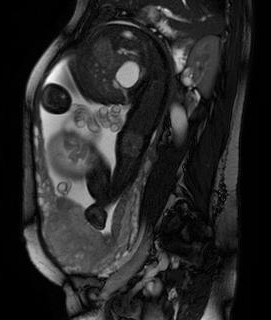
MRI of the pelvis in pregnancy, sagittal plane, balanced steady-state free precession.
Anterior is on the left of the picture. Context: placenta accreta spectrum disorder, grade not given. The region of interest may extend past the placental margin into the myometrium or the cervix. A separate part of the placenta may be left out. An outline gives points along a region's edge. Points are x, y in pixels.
The placental region of interest spans about 25% of the picture's height. It fills about 5% of the picture.
Placental region of interest: outline 132,192 126,254 99,275 65,272 44,242 44,212 59,199 74,202 94,232 110,237 119,201.